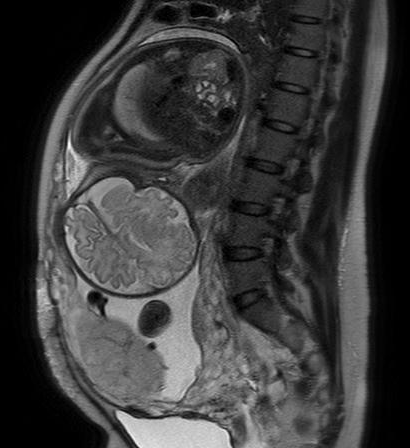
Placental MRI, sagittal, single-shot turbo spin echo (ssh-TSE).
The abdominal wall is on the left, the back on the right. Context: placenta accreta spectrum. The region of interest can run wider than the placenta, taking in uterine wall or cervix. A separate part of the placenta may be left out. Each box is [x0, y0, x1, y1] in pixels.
Placenta accreta region of interest: box [62, 305, 163, 405].
The region takes up about 4% of the picture's area.